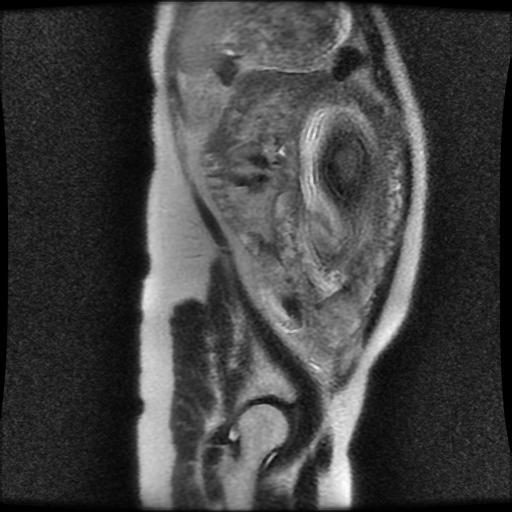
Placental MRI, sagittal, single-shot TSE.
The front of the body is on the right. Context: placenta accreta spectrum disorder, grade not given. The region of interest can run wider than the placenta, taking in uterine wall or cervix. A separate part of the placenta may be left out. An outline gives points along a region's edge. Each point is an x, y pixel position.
Placenta accreta region of interest: outline 291,220 281,223 274,236 294,281 300,310 307,321 309,339 314,345 327,348 348,341 387,264 388,228 384,224 378,236 369,242 342,289 323,298 315,282 309,279 301,260.
Measurements: The region fills about 2% of the picture. From top to bottom the region covers roughly 25% of the picture.